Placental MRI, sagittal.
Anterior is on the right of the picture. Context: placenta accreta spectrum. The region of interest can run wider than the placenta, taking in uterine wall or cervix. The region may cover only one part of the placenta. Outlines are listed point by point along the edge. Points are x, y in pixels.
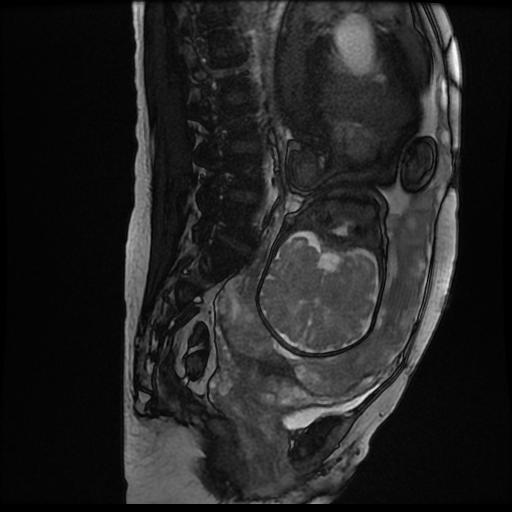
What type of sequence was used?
Balanced SSFP.
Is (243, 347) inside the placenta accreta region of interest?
Yes, it is inside.
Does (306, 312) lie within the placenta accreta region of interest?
No, it is outside.
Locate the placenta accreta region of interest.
Placenta accreta region of interest: outline 447,182 432,184 415,195 391,219 388,286 380,320 366,341 326,359 289,361 280,357 257,316 254,285 274,209 251,256 222,288 217,301 216,375 211,385 214,403 274,422 304,406 338,405 388,377 408,346 424,302.